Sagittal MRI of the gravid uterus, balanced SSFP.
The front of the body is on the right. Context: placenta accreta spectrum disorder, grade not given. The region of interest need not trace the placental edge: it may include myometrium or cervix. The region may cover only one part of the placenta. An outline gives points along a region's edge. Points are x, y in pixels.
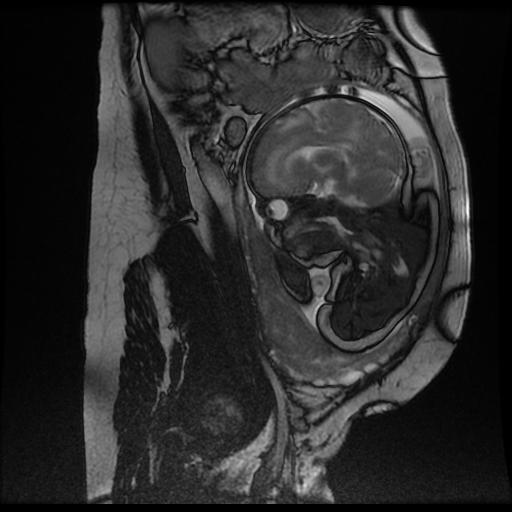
- The region of interest for placenta accreta spans about 35% of the picture's height.
Position of the region of interest for placenta accreta: outline (233, 200) (261, 339) (281, 375) (313, 387) (353, 383) (403, 349) (414, 330) (412, 313) (367, 352) (350, 355) (324, 343) (280, 283) (271, 250) (254, 217) (245, 204).